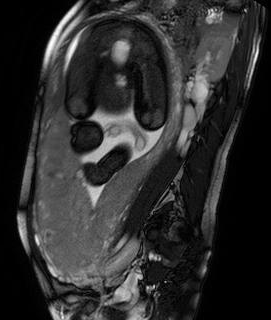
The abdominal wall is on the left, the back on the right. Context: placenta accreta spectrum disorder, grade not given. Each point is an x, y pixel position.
Placental MRI, sagittal, BTFE (balanced gradient echo).
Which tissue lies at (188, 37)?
Maternal bowel.
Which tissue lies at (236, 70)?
Paraspinal muscle.
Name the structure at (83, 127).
Fetal limb.
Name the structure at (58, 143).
Placenta.